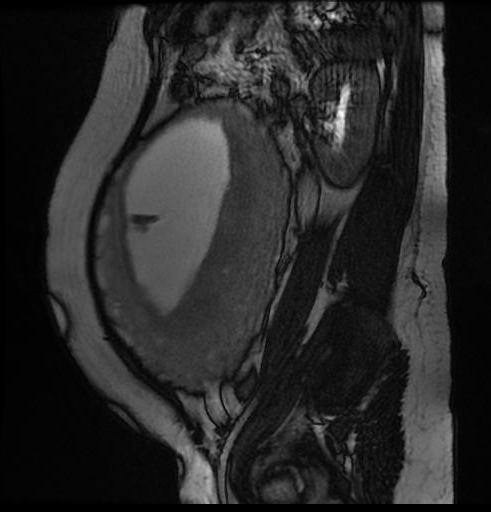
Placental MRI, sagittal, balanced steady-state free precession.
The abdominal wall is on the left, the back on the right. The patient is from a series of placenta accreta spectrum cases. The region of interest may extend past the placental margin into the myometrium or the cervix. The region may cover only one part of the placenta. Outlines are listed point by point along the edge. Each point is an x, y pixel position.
Position of the placenta accreta region of interest: outline (219, 96) (250, 108) (267, 131) (290, 179) (290, 206) (258, 334) (235, 374) (206, 392) (189, 393) (151, 371) (111, 320) (96, 267) (98, 222) (114, 174) (152, 133) (125, 182) (123, 232) (132, 277) (148, 306) (158, 314) (176, 307) (211, 240) (231, 170) (219, 122) (175, 119).
- The region spans about 60% of the picture's height.
- It takes up about 11% of the picture's area.